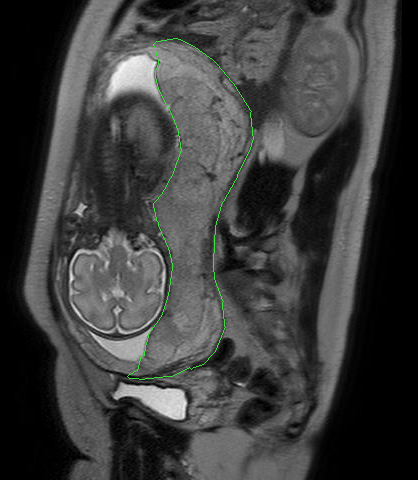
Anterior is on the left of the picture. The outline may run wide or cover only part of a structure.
MRI of the pelvis in pregnancy, sagittal plane, single-shot turbo spin echo, with an outline drawn in.
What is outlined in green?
The placental region of interest. At its thickest the region measures about 20% of its long extent. It takes up about 10% of the picture's area.